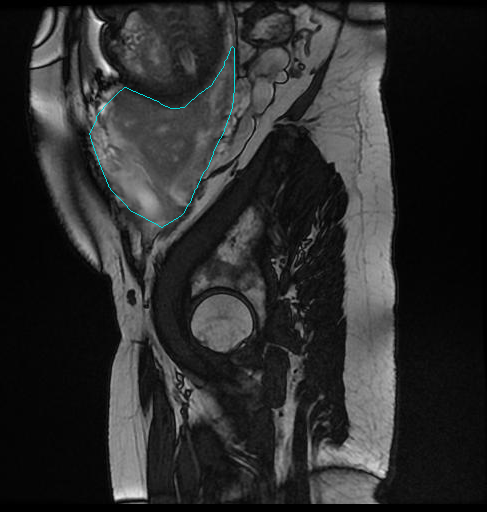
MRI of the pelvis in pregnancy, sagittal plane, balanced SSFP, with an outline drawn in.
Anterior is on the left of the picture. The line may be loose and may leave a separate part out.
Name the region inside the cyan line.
The placental region of interest. It is at most about 55% as thick as it is long.